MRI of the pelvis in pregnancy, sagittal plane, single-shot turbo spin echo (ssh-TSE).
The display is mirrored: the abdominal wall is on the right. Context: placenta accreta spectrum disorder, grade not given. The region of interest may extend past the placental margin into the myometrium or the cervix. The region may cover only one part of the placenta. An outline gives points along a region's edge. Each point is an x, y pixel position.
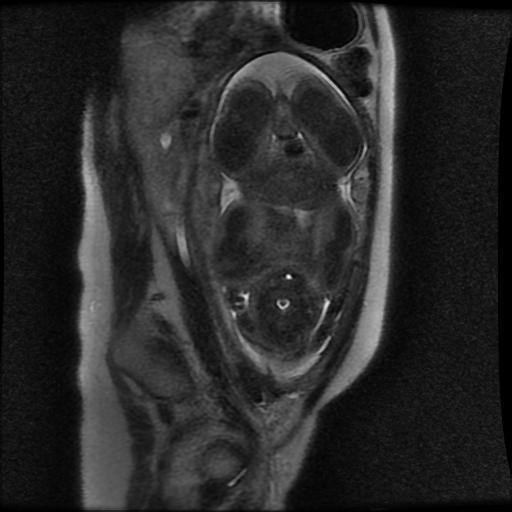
Position of the placental region of interest: outline 200,124 192,164 191,217 199,258 215,301 221,326 225,337 235,350 235,339 228,313 213,270 211,241 213,218 217,205 218,179 209,159 206,136.
At its thickest the region measures about 10% of its long extent.